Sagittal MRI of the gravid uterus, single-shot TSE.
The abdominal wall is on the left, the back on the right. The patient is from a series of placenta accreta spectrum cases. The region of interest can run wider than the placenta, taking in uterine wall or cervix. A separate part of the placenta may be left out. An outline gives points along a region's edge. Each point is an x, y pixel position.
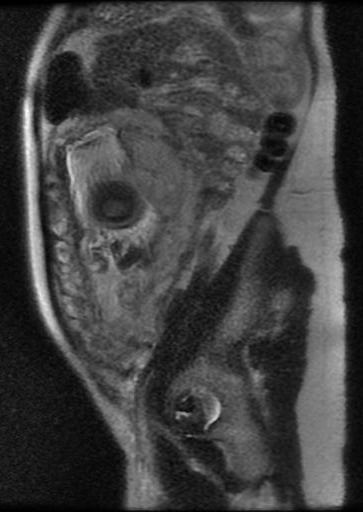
- The placenta accreta region of interest is at most about 30% as thick as it is long.
- It takes up about 5% of the picture's area.
Position of the placenta accreta region of interest: outline 134,109 168,124 199,165 201,203 188,250 176,284 160,316 154,318 143,306 151,281 153,240 162,221 108,114.